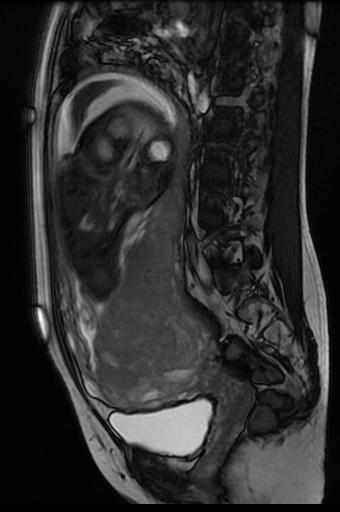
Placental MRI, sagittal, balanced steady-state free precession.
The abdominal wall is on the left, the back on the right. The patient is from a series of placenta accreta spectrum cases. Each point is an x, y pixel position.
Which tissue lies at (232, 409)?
Cervix.
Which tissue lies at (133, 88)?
Amniotic fluid.
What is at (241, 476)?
Subcutaneous fat.
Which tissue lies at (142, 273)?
Placenta.
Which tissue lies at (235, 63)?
Maternal vertebral body.